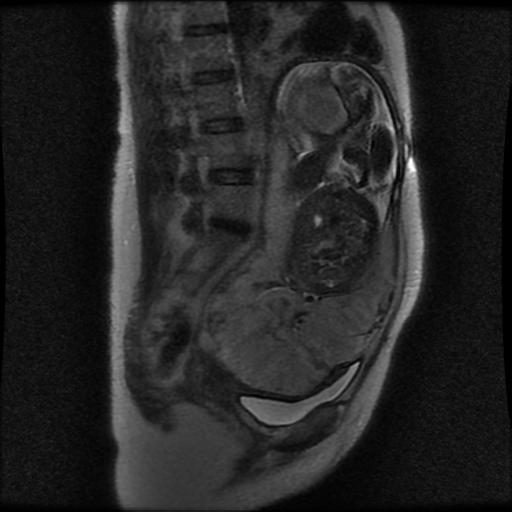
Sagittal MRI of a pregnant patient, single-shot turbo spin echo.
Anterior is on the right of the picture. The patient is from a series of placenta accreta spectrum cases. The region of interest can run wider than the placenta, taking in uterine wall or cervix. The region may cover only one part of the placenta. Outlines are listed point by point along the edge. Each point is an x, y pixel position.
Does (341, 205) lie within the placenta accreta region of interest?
No, it is outside.
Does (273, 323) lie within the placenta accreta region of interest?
Yes.
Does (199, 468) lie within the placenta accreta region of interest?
No, it is outside.
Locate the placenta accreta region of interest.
Placenta accreta region of interest: outline 267,121 258,241 210,295 192,334 195,386 214,397 241,389 290,399 322,388 370,345 395,289 392,207 373,256 345,293 309,298 282,280 295,209 287,183 291,156 282,131.